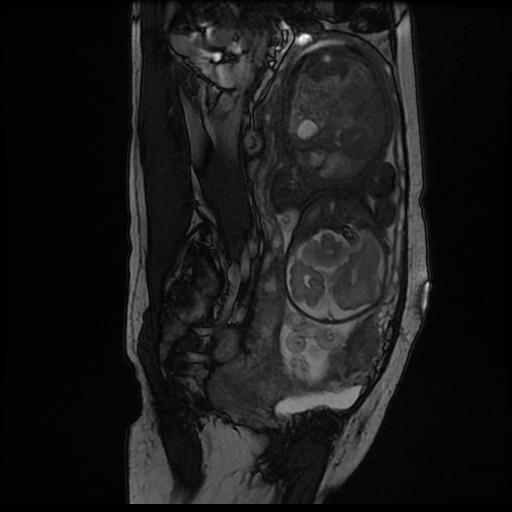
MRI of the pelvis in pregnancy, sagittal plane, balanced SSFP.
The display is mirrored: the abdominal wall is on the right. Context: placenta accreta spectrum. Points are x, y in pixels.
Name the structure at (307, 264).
Fetal brain.
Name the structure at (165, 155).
Paraspinal muscle.
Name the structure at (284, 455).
Pubic bone.
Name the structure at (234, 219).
Iliopsoas muscle.
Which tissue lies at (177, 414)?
Gluteal muscle.